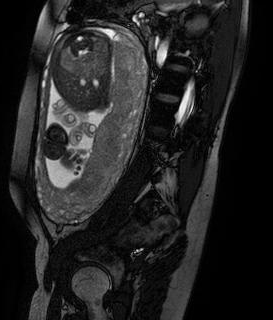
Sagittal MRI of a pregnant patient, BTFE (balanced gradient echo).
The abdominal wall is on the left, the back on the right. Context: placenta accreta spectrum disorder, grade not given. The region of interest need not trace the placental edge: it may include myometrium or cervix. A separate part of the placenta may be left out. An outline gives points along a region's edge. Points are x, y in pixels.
- The placental region of interest takes up about 9% of the picture's area.
- From top to bottom the region covers roughly 60% of the picture.
Position of the placental region of interest: outline 121,27 128,29 139,39 150,72 135,146 126,168 103,203 86,219 72,225 61,225 43,210 38,200 33,161 36,153 41,158 49,184 58,189 66,187 74,180 83,179 96,132 114,104 114,34.